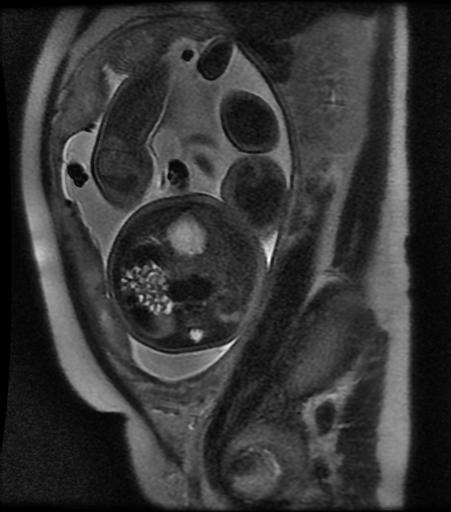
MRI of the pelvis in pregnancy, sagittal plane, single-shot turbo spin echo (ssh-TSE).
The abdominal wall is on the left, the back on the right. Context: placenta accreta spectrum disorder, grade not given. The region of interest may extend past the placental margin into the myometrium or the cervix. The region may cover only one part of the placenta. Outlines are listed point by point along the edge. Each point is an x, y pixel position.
- At its thickest the region of interest for placenta accreta measures about 15% of its long extent.
- It fills about 5% of the picture.
Region of interest for placenta accreta: outline 157,17 197,17 216,23 222,31 196,40 180,36 152,60 126,69 108,59 103,65 100,110 59,146 55,177 89,241 104,297 119,320 129,356 125,362 106,344 76,292 44,161 51,108 84,57 128,21.